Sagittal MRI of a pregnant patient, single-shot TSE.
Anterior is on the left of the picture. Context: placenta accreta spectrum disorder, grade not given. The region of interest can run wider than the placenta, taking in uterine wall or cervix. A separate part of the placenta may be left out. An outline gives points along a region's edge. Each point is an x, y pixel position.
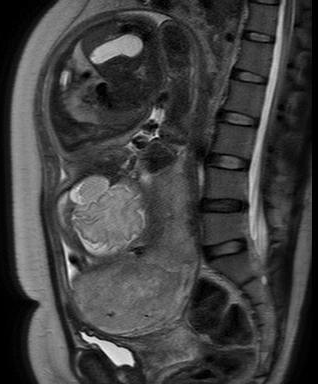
From top to bottom the region of interest for placenta accreta covers roughly 50% of the picture. It fills about 11% of the picture.
Region of interest for placenta accreta: outline (177, 164) (192, 170) (197, 269) (179, 321) (180, 333) (166, 345) (132, 349) (102, 337) (76, 318) (69, 291) (79, 273) (141, 250) (156, 235) (154, 179).